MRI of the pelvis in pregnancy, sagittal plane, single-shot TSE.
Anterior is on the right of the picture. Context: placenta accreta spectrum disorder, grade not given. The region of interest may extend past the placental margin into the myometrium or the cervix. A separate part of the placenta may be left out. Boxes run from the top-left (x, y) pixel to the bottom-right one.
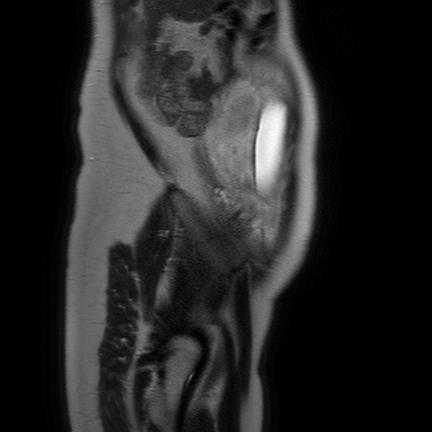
At its thickest the placental region of interest measures about 40% of its long extent.
Position of the placental region of interest: box (205, 76) to (261, 207).